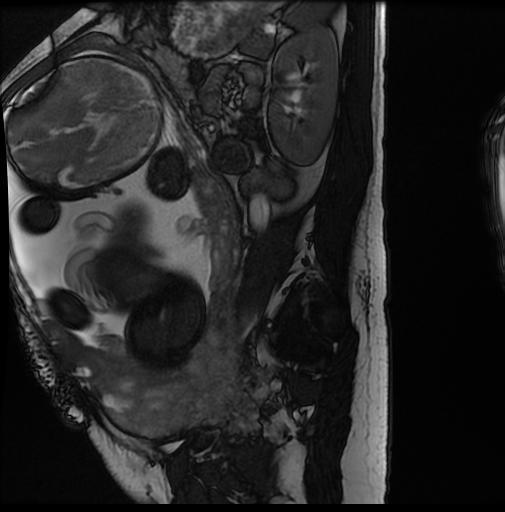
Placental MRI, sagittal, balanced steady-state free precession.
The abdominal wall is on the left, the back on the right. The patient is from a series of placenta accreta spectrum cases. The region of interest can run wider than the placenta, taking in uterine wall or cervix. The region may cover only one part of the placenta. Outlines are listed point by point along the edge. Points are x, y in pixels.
- From top to bottom the region of interest for placenta accreta covers roughly 55% of the picture.
- It fills about 7% of the picture.
Position of the region of interest for placenta accreta: outline (202, 167) (228, 185) (241, 213) (235, 319) (242, 378) (230, 409) (205, 431) (179, 440) (148, 440) (113, 424) (77, 382) (57, 355) (46, 320) (143, 370) (181, 370) (190, 363) (206, 340) (214, 291) (213, 255) (195, 179).